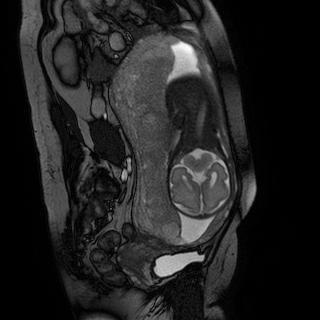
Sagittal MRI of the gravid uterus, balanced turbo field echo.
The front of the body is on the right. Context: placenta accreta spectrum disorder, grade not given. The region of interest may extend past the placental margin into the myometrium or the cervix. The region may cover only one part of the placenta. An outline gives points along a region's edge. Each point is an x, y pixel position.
- The placental region of interest takes up about 9% of the picture's area.
- It is at most about 25% as thick as it is long.
Position of the placental region of interest: outline 157,34 142,37 130,47 110,81 108,96 135,159 132,210 140,237 159,248 182,249 187,248 179,234 164,177 171,133 164,112 162,82 172,55 169,45.